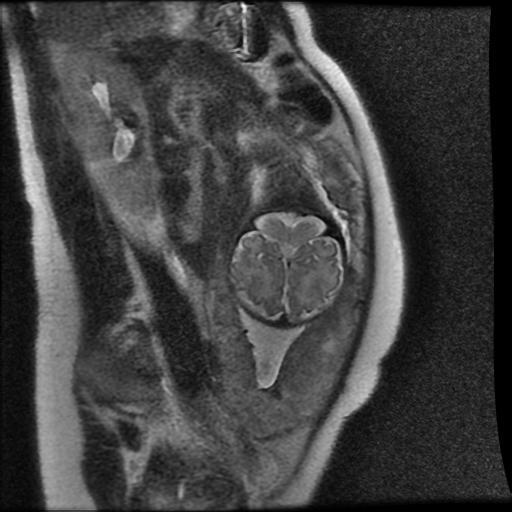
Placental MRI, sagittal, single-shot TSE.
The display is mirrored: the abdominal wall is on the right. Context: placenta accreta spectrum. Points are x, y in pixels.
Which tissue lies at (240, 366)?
Placenta.
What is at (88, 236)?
Paraspinal muscle.
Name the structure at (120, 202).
Maternal kidney.
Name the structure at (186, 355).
Iliopsoas muscle.
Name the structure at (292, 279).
Fetal brain.